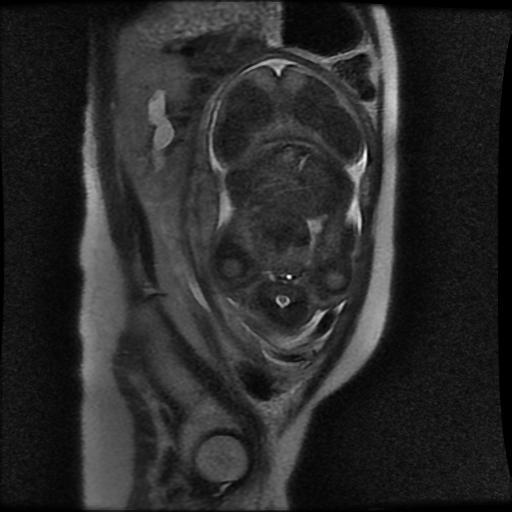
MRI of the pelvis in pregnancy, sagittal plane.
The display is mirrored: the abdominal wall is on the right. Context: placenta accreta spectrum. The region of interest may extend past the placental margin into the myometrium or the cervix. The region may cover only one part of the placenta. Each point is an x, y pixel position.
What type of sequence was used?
Single-shot fast spin echo.
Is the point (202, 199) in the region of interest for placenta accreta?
Yes.
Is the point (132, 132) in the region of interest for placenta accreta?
No.